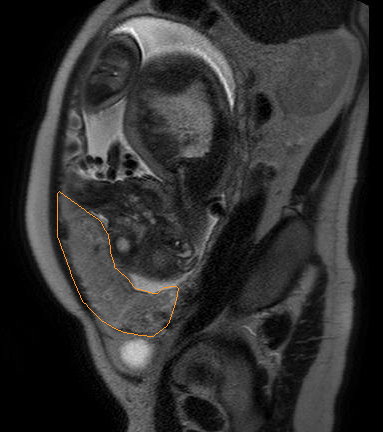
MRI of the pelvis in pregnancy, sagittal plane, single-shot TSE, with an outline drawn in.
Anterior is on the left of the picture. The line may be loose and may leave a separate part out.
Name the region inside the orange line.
The placenta accreta region of interest. It spans about 35% of the picture's height.